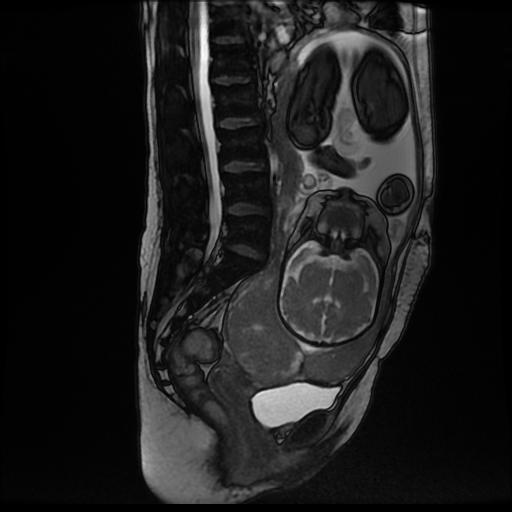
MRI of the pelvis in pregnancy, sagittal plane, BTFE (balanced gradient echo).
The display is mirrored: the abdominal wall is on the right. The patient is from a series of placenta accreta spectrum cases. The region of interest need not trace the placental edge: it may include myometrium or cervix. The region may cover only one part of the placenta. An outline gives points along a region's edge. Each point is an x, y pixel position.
Placenta accreta region of interest: outline 290,64 274,88 271,141 278,149 279,171 271,252 266,266 240,283 232,296 223,322 221,356 208,376 211,390 223,404 236,404 265,386 297,380 334,385 349,378 368,355 385,309 381,305 377,322 362,338 310,356 299,349 275,317 276,272 301,165 287,139.
The region spans about 65% of the picture's height.